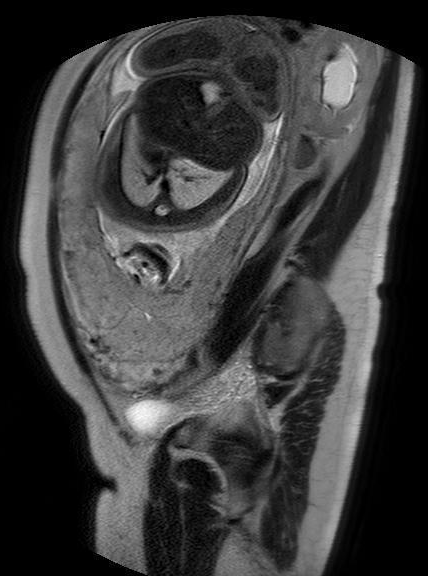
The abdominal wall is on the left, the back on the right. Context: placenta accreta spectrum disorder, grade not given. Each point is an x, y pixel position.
Sagittal MRI of a pregnant patient, single-shot TSE.
Maternal kidney: (340, 85).
Fetal trunk: (172, 105).
Placenta: (71, 215).
Iliopsoas muscle: (234, 325).
Hip or thigh muscle: (194, 502).
Subcutaneous fat: (125, 513).